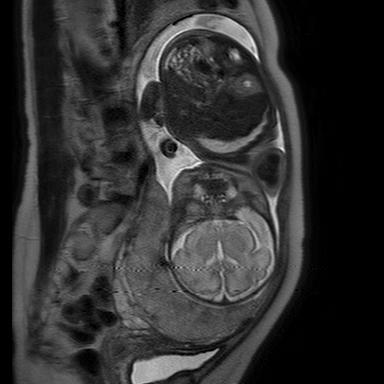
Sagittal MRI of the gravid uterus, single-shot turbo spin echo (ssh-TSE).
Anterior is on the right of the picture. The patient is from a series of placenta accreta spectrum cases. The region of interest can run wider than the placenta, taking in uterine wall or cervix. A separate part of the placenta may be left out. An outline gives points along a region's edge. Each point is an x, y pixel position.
Position of the placenta accreta region of interest: outline 151,176 113,270 121,323 111,328 102,356 112,372 154,352 228,340 249,325 255,310 255,303 240,308 202,307 175,289 161,254 166,194.
- At its thickest the region measures about 35% of its long extent.